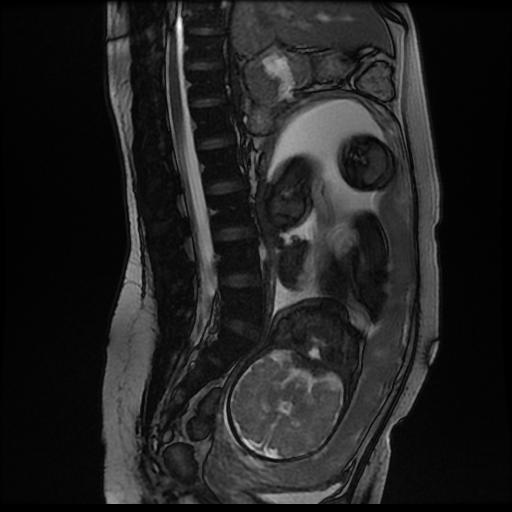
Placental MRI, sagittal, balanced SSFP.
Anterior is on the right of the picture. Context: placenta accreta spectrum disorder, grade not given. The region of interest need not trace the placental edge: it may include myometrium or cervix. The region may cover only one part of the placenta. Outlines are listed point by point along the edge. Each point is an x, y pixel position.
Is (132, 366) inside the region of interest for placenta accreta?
No, it lies outside the region.
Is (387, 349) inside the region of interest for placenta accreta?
Yes, it is inside.
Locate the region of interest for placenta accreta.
Region of interest for placenta accreta: outline 390,190 380,195 379,216 389,234 396,277 371,344 355,406 338,441 321,456 302,466 266,468 253,466 219,431 206,460 209,477 234,486 317,490 332,483 359,448 372,418 394,383 405,347 416,282 415,241.